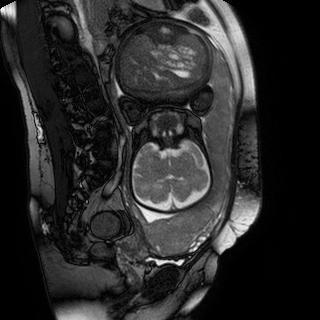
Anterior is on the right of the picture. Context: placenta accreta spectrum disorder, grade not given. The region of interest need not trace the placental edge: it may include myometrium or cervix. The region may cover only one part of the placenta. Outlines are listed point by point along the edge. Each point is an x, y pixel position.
MRI of the pelvis in pregnancy, sagittal plane, balanced turbo field echo.
Placenta accreta region of interest: outline 216,49 212,73 215,102 203,125 214,171 214,188 203,203 185,214 168,220 154,220 149,224 131,204 132,231 116,243 117,254 121,259 137,262 150,255 177,255 201,250 213,237 224,217 233,151 234,99 227,59.
Measurements: The region takes up about 7% of the picture's area.